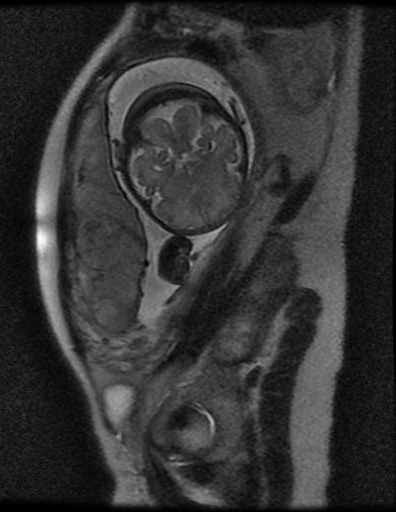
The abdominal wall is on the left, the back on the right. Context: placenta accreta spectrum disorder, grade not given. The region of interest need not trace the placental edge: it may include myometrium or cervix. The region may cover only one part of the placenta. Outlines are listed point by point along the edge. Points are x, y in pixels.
Sagittal MRI of the gravid uterus, single-shot TSE.
Placental region of interest: outline 107,80 106,155 145,252 135,319 150,326 167,312 170,327 162,357 145,372 126,372 93,356 78,329 70,289 71,140.
The region spans about 55% of the picture's height.